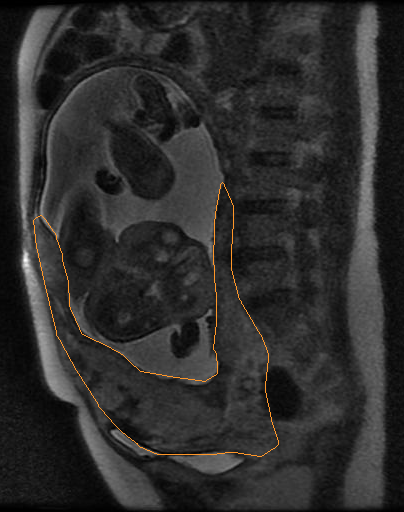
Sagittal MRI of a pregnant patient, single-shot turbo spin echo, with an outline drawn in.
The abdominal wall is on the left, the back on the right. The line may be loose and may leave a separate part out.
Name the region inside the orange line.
The placental region of interest. From top to bottom the region covers roughly 55% of the picture.